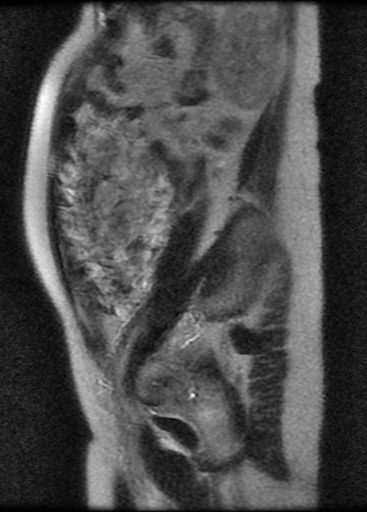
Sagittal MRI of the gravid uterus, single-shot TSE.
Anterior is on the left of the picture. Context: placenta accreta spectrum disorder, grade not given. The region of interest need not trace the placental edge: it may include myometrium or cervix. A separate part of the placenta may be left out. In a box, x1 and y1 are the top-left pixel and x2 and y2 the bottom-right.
Placental region of interest: box x1=58 y1=117 x2=166 y2=309.
- The region spans about 40% of the picture's height.